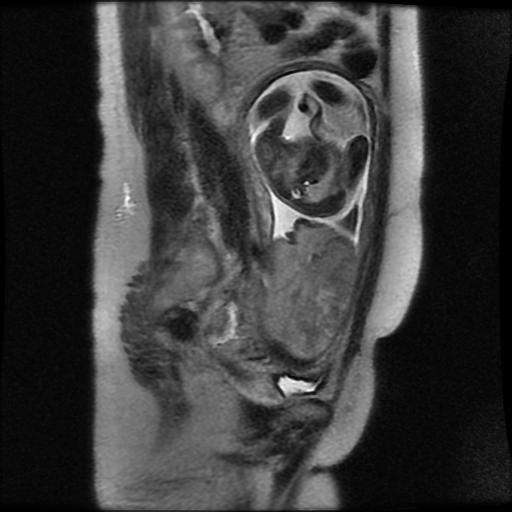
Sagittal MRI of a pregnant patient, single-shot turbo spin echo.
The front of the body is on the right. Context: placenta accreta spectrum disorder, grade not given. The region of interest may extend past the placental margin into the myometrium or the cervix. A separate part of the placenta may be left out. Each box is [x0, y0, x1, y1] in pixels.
The placenta accreta region of interest spans about 25% of the picture's height.
Placenta accreta region of interest: box [260, 224, 361, 364].